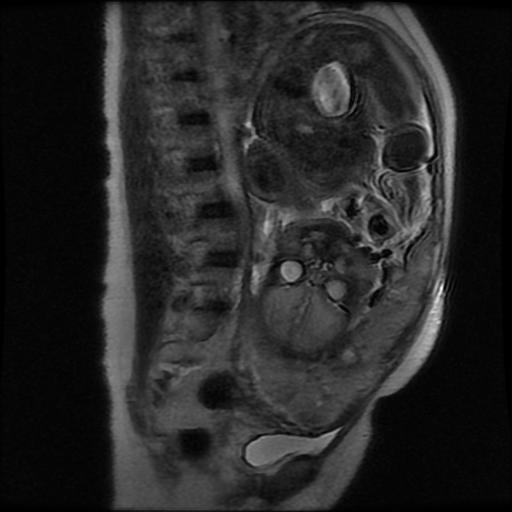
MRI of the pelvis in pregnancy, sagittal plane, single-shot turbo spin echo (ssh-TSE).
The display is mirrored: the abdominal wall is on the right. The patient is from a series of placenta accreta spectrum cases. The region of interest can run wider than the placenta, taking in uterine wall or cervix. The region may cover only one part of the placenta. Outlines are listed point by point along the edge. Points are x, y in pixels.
- The placenta accreta region of interest fills about 6% of the picture.
Position of the placenta accreta region of interest: outline (433, 220) (409, 251) (407, 266) (391, 266) (377, 310) (355, 328) (358, 359) (352, 364) (300, 364) (277, 355) (256, 318) (257, 294) (244, 298) (232, 360) (239, 388) (257, 415) (308, 435) (344, 420) (390, 366) (433, 289) (441, 249).